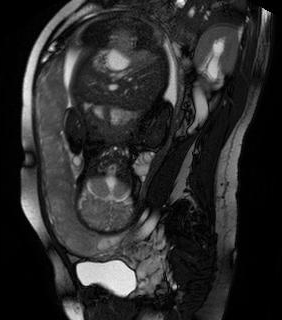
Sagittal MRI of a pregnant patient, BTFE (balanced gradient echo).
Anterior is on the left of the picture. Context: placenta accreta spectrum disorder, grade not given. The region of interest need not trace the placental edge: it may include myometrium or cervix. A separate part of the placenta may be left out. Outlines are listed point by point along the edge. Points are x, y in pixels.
- At its thickest the placenta accreta region of interest measures about 15% of its long extent.
- It spans about 65% of the picture's height.
Position of the placenta accreta region of interest: outline 60,54 63,54 61,81 66,91 61,143 70,163 73,218 85,232 95,237 110,237 127,231 115,253 107,259 92,259 65,248 53,232 44,202 35,83 40,68.